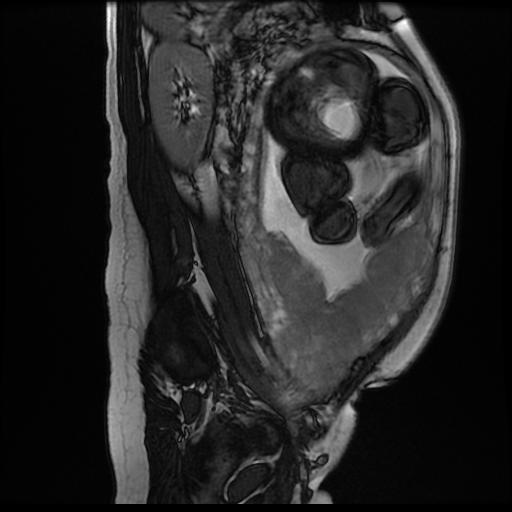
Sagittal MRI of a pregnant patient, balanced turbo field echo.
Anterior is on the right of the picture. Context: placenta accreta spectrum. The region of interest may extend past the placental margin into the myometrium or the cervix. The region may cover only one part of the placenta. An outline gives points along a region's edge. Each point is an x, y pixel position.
Placenta accreta region of interest: outline (424, 221) (372, 254) (369, 280) (331, 305) (318, 271) (284, 236) (252, 221) (238, 224) (241, 263) (268, 342) (298, 389) (330, 393) (422, 294) (435, 264).
The region takes up about 7% of the picture's area.